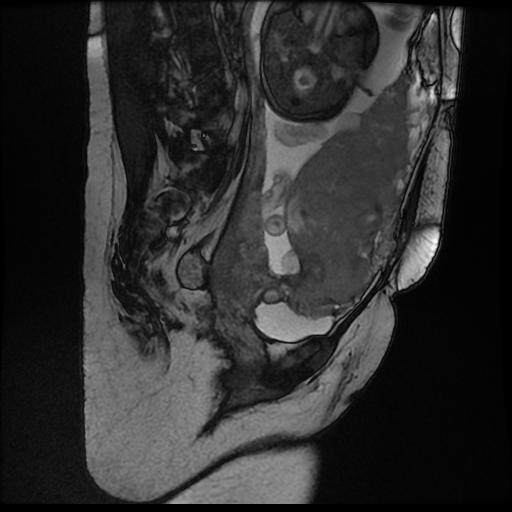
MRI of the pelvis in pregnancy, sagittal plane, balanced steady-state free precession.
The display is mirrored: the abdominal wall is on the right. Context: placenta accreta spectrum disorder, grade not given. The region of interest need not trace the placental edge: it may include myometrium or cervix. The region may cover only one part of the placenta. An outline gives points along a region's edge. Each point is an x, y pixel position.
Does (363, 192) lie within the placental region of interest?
Yes, it is inside.
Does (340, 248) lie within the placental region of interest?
Yes, it is inside.
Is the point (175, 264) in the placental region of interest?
No.
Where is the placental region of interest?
Placental region of interest: outline 407,70 297,174 286,211 301,261 293,276 276,275 270,267 261,221 263,137 259,123 251,122 213,265 214,296 230,317 254,318 259,302 267,300 283,300 309,318 338,317 354,306 384,259 409,183 418,112.